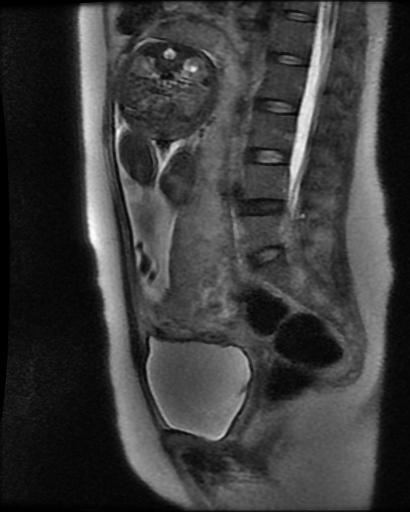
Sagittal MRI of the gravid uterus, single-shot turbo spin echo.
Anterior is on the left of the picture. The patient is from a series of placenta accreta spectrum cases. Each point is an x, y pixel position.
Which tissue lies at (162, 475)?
Subcutaneous fat.
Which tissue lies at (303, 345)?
Rectum or sigmoid colon.
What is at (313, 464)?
Gluteal muscle.
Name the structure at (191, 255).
Placenta.
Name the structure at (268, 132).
Maternal vertebral body.